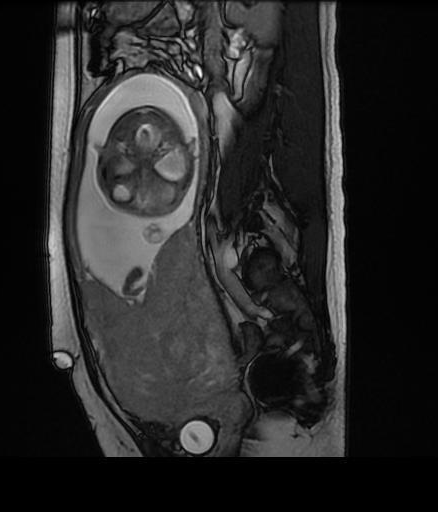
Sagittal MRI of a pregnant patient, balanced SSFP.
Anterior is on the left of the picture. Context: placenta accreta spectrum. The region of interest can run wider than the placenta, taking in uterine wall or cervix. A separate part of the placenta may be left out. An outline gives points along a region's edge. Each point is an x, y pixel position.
Placental region of interest: outline 193,219 228,334 234,387 250,406 251,415 227,430 206,417 171,424 121,407 91,350 82,313 81,271 122,300 148,305 149,275 160,251.
The region spans about 40% of the picture's height.